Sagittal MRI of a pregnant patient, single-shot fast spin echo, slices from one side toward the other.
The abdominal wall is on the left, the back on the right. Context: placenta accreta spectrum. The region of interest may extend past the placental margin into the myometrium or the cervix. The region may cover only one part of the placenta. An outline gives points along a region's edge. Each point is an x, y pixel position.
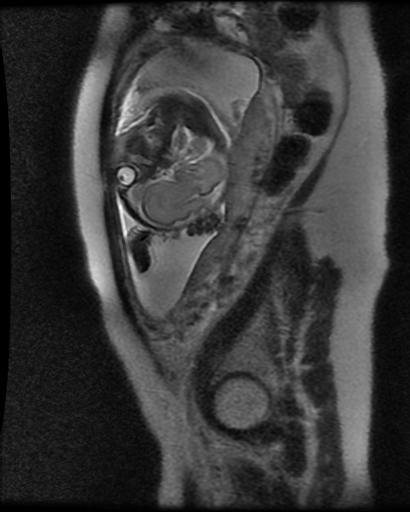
Image 1: region of interest for placenta accreta, outline 261,87 275,105 277,133 249,215 192,336 182,342 157,339 153,337 171,317 205,247 228,219 230,158 244,132 245,113.
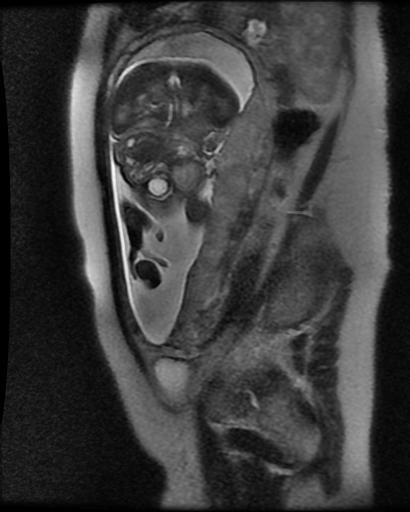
Image 2: region of interest, outline 257,87 270,128 268,168 227,276 214,334 201,353 188,358 165,344 176,333 210,224 221,154.
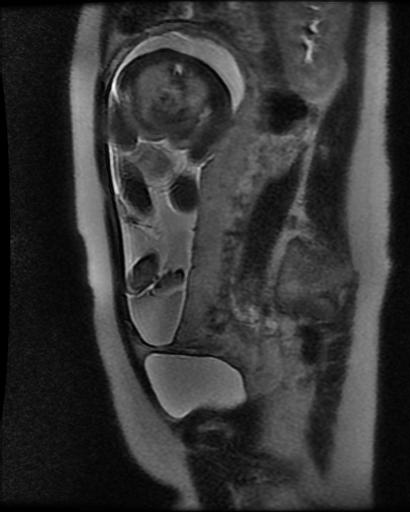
Image 3: region of interest, outline 254,78 261,161 228,277 227,329 199,346 177,347 196,256 199,187 206,166 235,135.
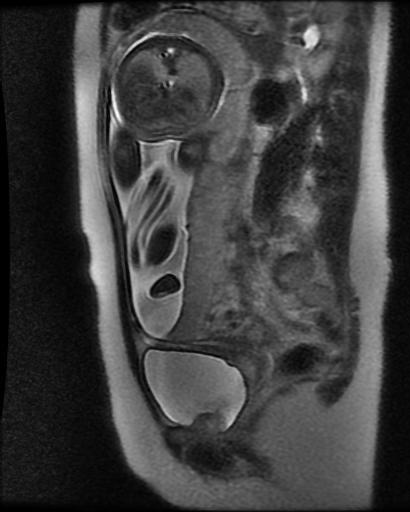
Image 4: region of interest, outline 175,9 201,12 227,29 257,70 246,99 253,131 238,216 254,262 251,305 272,335 269,365 236,351 167,339 184,307 188,209 208,165 211,130 231,90 208,43 180,30 154,30 157,13.
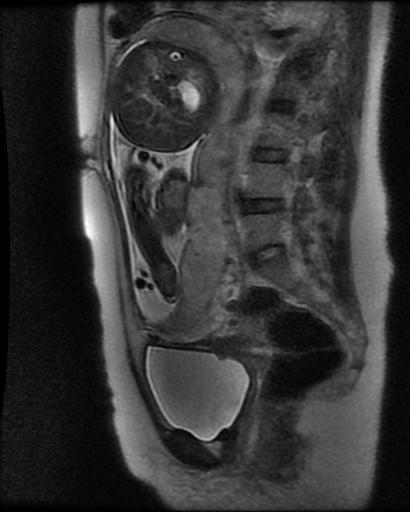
Image 5: region of interest, outline 171,11 231,30 251,64 249,111 233,147 227,193 242,262 238,306 250,321 263,322 267,343 255,353 170,342 158,332 180,299 197,161 223,106 223,82 208,53 141,35.
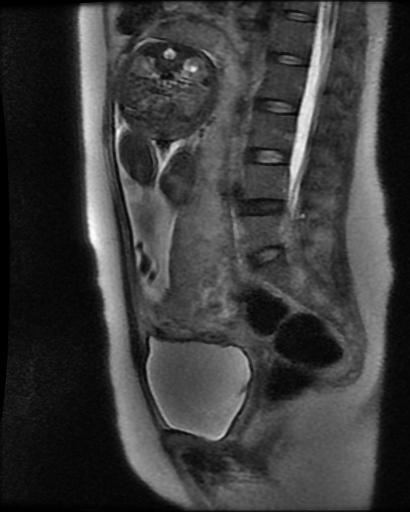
Image 6: region of interest, outline 182,14 212,25 230,41 245,66 235,99 227,178 226,225 235,322 209,338 163,334 157,312 171,294 174,228 197,190 204,139 225,89 221,57 149,33.
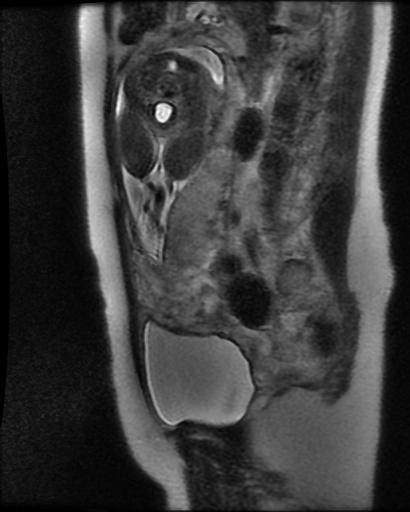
Image 7: region of interest, outline 224,58 230,59 239,75 243,98 233,132 219,277 226,311 215,329 205,334 183,332 158,319 166,277 164,250 171,208 214,150 226,100.
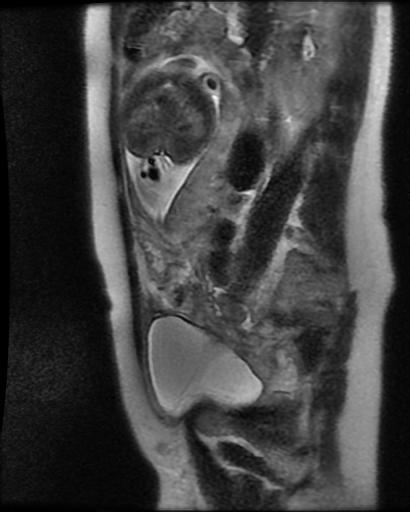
Image 8: region of interest, outline 226,71 244,104 225,160 222,198 209,225 188,246 172,244 164,223 191,172 209,149 222,126 223,81.